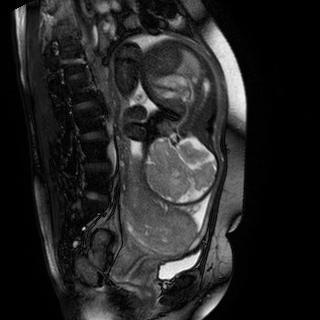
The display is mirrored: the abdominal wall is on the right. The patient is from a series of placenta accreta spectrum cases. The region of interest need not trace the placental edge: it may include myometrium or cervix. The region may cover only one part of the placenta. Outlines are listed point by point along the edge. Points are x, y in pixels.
Placental MRI, sagittal, balanced steady-state free precession.
From top to bottom the placenta accreta region of interest covers roughly 40% of the picture.
Position of the placenta accreta region of interest: outline 125,152 117,152 122,246 109,274 117,282 138,286 146,283 156,265 190,252 198,244 199,233 181,209 157,208 148,200 140,183 139,159.